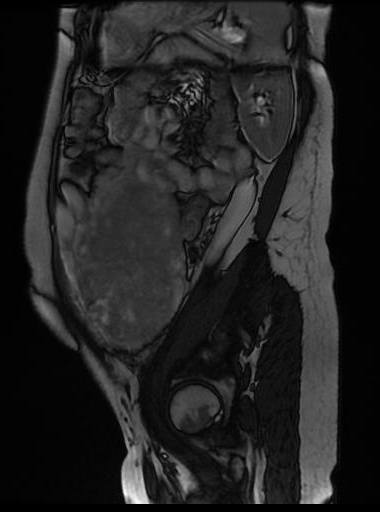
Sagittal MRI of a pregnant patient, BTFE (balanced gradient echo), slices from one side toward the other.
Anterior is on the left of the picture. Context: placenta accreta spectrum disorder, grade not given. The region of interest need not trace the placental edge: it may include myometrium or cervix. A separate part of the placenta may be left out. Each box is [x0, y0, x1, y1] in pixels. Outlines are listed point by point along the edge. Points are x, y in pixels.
Image 1: region of interest for placenta accreta, box [80, 179, 184, 345].
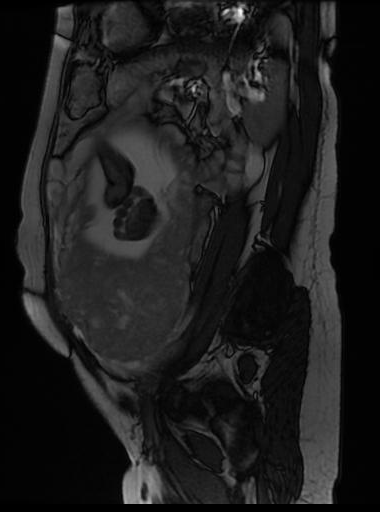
Image 2: region of interest, outline 189,170 192,205 178,311 162,340 144,355 127,359 106,356 94,347 71,312 61,278 73,251 84,199 80,232 98,245 139,255 159,231 182,174.
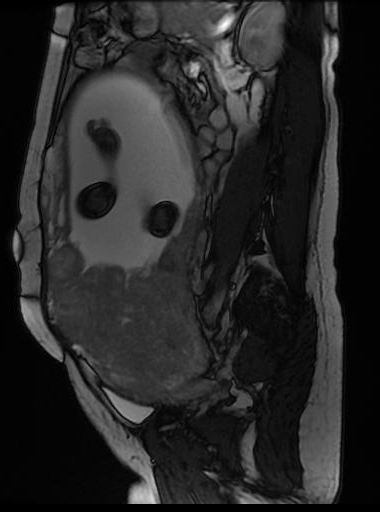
Image 3: region of interest, outline 201,191 189,293 208,342 205,374 163,393 136,392 68,331 56,305 53,256 70,245 76,270 128,268 147,277.
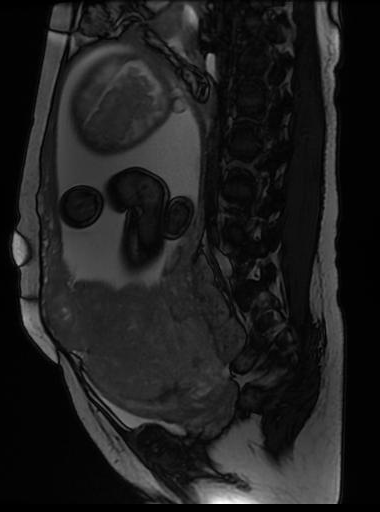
Image 4: region of interest, outline 202,204 201,236 186,272 188,286 208,347 233,387 204,419 124,411 88,379 73,354 44,326 40,310 44,263 58,238 69,257 74,283 78,277 110,278 115,286 139,278 150,282 193,233.
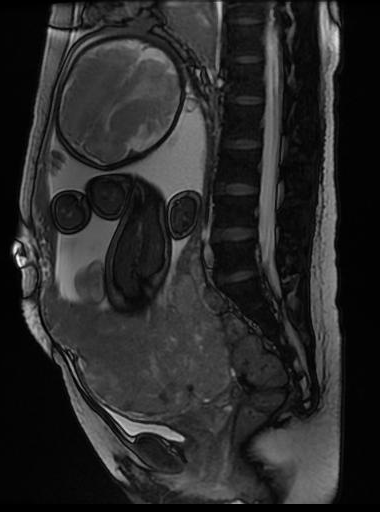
Image 5: region of interest, outline 188,249 187,268 224,337 240,394 234,419 209,441 101,405 50,328 44,307 50,281 68,300 149,320 157,305 169,304.
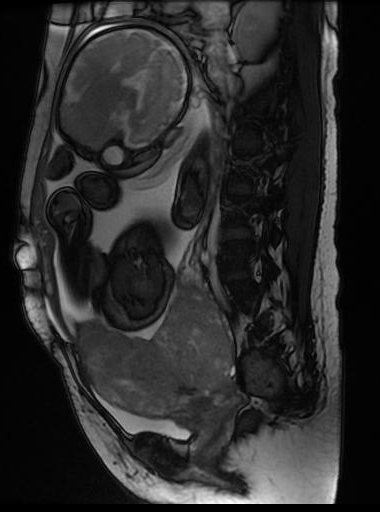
Image 6: region of interest, outline 195,256 232,327 234,373 223,383 235,384 244,401 220,429 204,433 104,400 84,369 75,335 89,322 147,340.
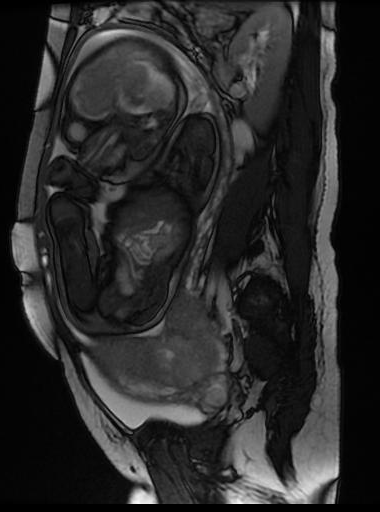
Image 7: region of interest, outline 180,289 206,315 217,353 213,376 168,401 129,393 97,350 104,338 165,328.